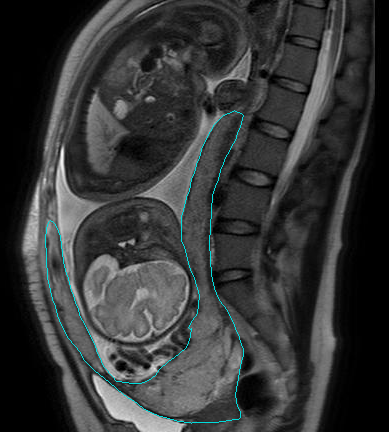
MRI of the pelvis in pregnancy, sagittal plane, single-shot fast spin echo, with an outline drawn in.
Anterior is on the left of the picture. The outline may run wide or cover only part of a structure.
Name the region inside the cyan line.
The placental region of interest. It takes up about 9% of the picture's area.